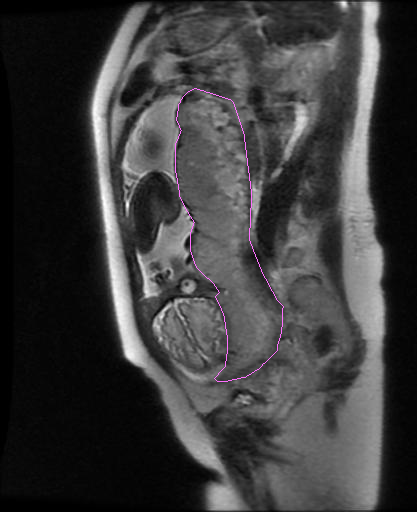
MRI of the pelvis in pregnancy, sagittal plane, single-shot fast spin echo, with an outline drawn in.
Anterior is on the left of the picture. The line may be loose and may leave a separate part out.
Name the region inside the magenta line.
The region of interest for placenta accreta. At its thickest the region measures about 25% of its long extent.